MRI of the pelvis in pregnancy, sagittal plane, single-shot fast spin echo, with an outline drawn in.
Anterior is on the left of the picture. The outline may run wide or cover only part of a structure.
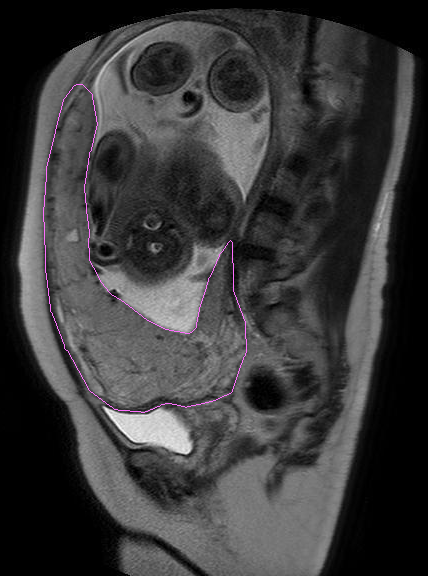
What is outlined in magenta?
The placental region of interest. It spans about 55% of the picture's height.